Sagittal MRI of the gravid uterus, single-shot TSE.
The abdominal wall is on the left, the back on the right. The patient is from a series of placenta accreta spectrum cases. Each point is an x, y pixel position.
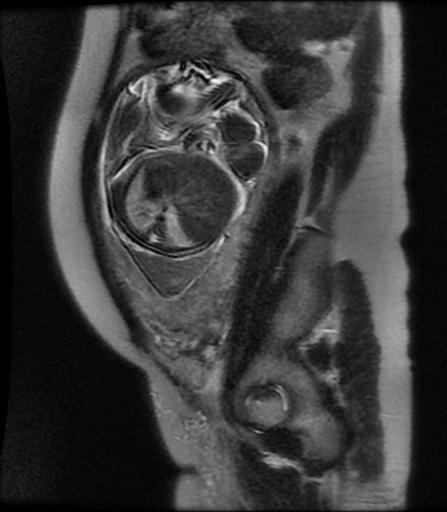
Maternal bowel: (302, 28) and (285, 91).
Subcutaneous fat: (378, 176) and (378, 233).
Iliopsoas muscle: (273, 231) and (260, 298).
Placenta: (206, 336).
Hip bone: (280, 439).